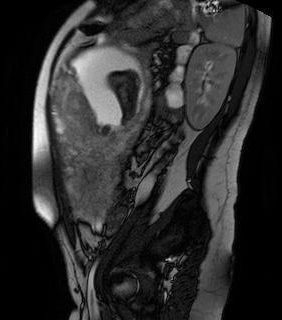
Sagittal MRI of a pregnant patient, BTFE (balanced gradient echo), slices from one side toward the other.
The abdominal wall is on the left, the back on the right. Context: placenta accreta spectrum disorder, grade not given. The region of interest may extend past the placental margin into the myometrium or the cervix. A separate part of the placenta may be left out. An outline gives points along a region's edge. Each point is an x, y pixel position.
Image 1: placental region of interest, outline (62, 68) (78, 85) (97, 130) (105, 136) (112, 128) (124, 130) (141, 111) (142, 100) (150, 96) (116, 200) (98, 233) (76, 218) (64, 188) (50, 102) (51, 86).
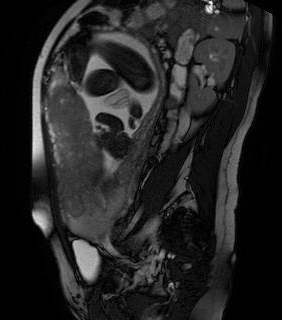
Image 2: region of interest, outline (55, 87) (72, 88) (86, 109) (88, 131) (100, 152) (99, 202) (105, 208) (107, 184) (128, 156) (134, 134) (157, 102) (159, 108) (136, 195) (127, 214) (99, 243) (71, 232) (61, 221) (44, 112) (45, 97).
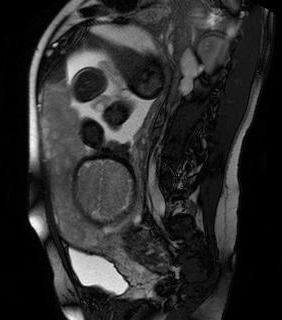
Image 3: region of interest, outline (57, 82) (65, 82) (67, 104) (76, 117) (74, 135) (83, 146) (83, 154) (73, 164) (69, 199) (80, 217) (102, 233) (92, 250) (82, 250) (66, 241) (49, 194) (40, 111) (44, 88).
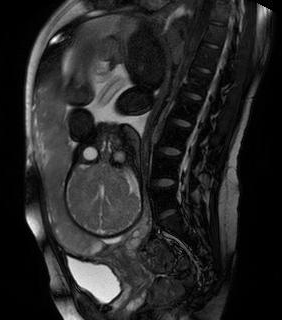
Image 4: region of interest, outline (58, 76) (60, 76) (63, 104) (61, 121) (70, 150) (68, 166) (62, 184) (62, 202) (69, 222) (72, 226) (106, 245) (122, 244) (153, 276) (143, 285) (138, 286) (132, 283) (119, 269) (106, 260) (73, 255) (62, 247) (51, 229) (42, 174) (36, 157) (33, 137) (33, 113) (35, 97) (39, 88) (45, 82).
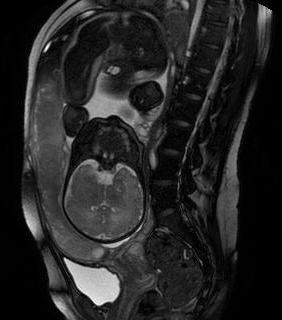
Image 5: region of interest, outline (55, 79) (64, 133) (58, 201) (65, 220) (76, 233) (107, 252) (104, 263) (76, 261) (60, 251) (47, 230) (27, 151) (34, 100) (39, 89).
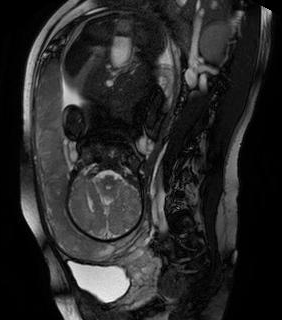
Image 6: region of interest, outline (49, 66) (59, 67) (61, 81) (66, 218) (82, 236) (111, 244) (110, 256) (100, 261) (80, 261) (65, 253) (45, 223) (35, 179) (32, 113) (36, 80) (41, 69).
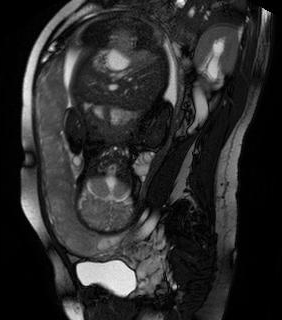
Image 7: region of interest, outline (60, 54) (63, 54) (61, 81) (66, 91) (61, 143) (70, 163) (73, 218) (85, 232) (95, 237) (110, 237) (127, 231) (115, 253) (107, 259) (92, 259) (65, 248) (53, 232) (44, 202) (35, 83) (40, 68).
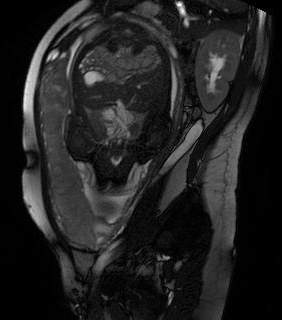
Image 8: region of interest, outline (66, 49) (68, 56) (64, 80) (68, 104) (63, 120) (62, 142) (63, 149) (80, 179) (82, 193) (94, 220) (93, 251) (79, 249) (66, 239) (52, 215) (45, 181) (43, 144) (38, 120) (40, 78) (45, 65).
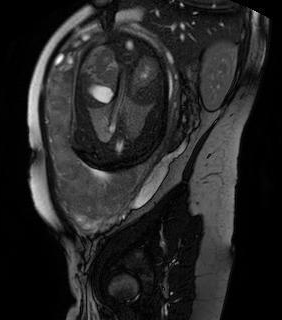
Image 9: region of interest, outline (70, 66) (66, 129) (69, 151) (81, 168) (93, 179) (110, 181) (115, 176) (150, 163) (157, 155) (129, 205) (127, 217) (117, 225) (90, 237) (76, 232) (59, 207) (44, 125) (44, 97) (49, 80) (55, 73).
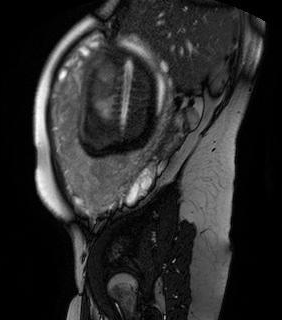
Image 10: region of interest, outline (75, 73) (81, 74) (76, 137) (91, 160) (141, 149) (150, 142) (161, 115) (166, 114) (163, 136) (153, 155) (118, 211) (106, 217) (85, 216) (72, 203) (57, 168) (48, 122) (51, 102) (60, 84).